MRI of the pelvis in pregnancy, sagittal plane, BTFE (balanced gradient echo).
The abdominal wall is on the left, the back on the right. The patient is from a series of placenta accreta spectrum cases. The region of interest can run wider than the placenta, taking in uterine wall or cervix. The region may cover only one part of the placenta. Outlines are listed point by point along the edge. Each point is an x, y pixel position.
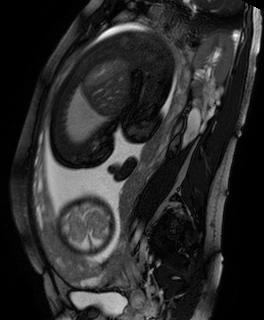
From top to bottom the placental region of interest covers roughly 55% of the picture.
Placental region of interest: outline 170,116 174,116 175,120 164,158 140,188 133,214 131,280 126,285 109,289 73,287 55,270 37,231 36,207 43,184 49,198 57,240 61,246 80,259 104,262 116,248 122,233 120,193 140,165 149,140.